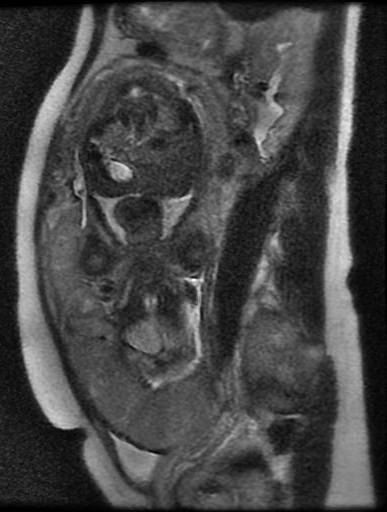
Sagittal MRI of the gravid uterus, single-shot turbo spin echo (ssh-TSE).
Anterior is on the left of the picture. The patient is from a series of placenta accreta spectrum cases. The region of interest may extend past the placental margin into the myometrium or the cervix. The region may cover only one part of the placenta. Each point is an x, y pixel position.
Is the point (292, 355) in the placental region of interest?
No, it lies outside the region.
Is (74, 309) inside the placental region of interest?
Yes, it is inside.
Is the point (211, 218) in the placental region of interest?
No.